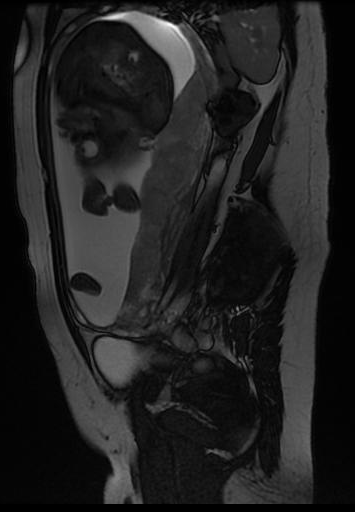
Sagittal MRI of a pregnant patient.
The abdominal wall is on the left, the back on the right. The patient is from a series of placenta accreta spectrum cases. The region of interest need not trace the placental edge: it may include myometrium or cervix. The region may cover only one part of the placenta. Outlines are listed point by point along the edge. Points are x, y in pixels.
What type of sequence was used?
BTFE (balanced gradient echo).
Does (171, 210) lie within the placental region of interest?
Yes.
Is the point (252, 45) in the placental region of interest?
No, it is outside.
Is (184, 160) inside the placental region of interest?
Yes, it lies within the region.
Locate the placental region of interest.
Placental region of interest: outline 199,72 210,94 204,106 211,141 190,217 153,316 155,332 122,336 109,330 131,279 145,178 176,102.